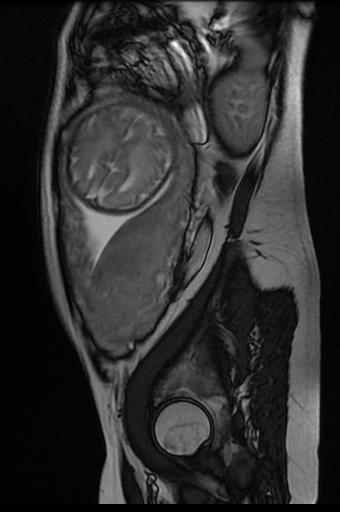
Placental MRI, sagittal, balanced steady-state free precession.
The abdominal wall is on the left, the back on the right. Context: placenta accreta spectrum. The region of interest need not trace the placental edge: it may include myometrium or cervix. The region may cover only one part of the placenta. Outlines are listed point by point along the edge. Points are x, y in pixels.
{"placental region of interest": "outline 188,170 195,176 192,203 170,302 149,336 112,357 78,314 100,255 126,222"}
The region takes up about 6% of the picture's area.